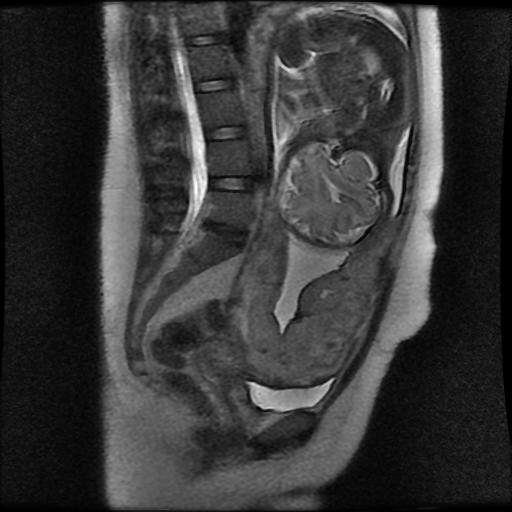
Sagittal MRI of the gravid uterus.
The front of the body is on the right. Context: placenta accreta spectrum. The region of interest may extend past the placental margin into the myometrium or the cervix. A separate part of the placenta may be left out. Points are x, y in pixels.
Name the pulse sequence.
Single-shot turbo spin echo (ssh-TSE).
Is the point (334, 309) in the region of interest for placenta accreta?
Yes, it is inside.
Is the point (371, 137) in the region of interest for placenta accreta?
No.
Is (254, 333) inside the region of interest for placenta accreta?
Yes.